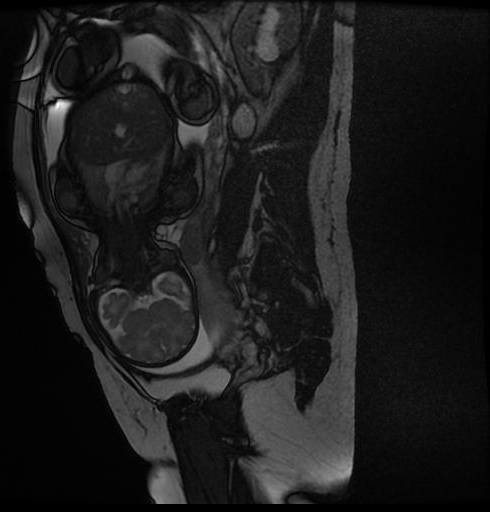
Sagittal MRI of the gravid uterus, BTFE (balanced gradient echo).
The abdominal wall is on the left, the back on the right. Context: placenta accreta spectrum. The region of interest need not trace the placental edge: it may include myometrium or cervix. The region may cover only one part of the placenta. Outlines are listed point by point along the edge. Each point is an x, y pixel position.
Position of the placenta accreta region of interest: outline 217,115 227,144 218,187 216,268 236,307 243,331 242,341 226,354 212,352 199,305 196,275 182,242 186,226 204,198 208,182 205,144 211,121.
Measurements: From top to bottom the region covers roughly 45% of the picture. It fills about 2% of the picture.